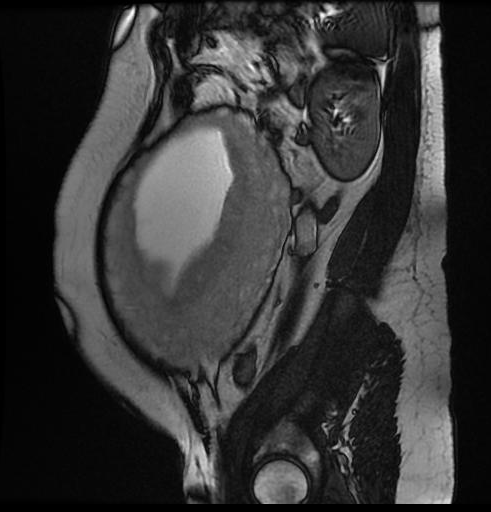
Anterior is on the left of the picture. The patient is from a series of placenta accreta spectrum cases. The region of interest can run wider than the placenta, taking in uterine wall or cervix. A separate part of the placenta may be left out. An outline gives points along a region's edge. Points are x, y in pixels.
Sagittal MRI of the gravid uterus, balanced steady-state free precession.
{"region of interest for placenta accreta": "outline (210, 107) (244, 111) (262, 130) (289, 187) (287, 228) (272, 277) (231, 347) (207, 362) (165, 363) (122, 323) (106, 287) (111, 205) (126, 173) (160, 141) (134, 194) (134, 239) (127, 246) (168, 260) (167, 289) (176, 298) (188, 271) (212, 245) (233, 170) (223, 137) (213, 129) (165, 137) (192, 111)"}
The region takes up about 10% of the picture's area.